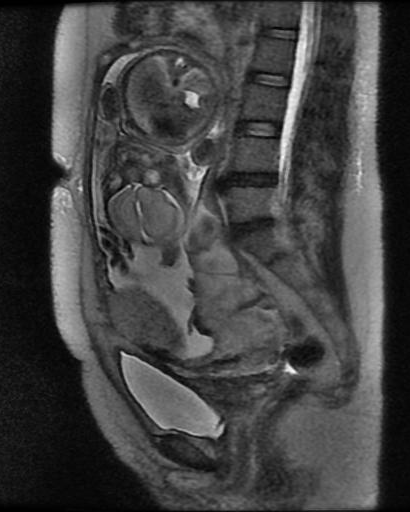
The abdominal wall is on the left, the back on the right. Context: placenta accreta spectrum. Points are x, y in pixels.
MRI of the pelvis in pregnancy, sagittal plane, single-shot fast spin echo.
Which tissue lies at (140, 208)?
Fetal brain.
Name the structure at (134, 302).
Placenta.
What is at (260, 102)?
Maternal vertebral body.
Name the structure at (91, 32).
Subcutaneous fat.
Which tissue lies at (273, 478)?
Rectum or sigmoid colon.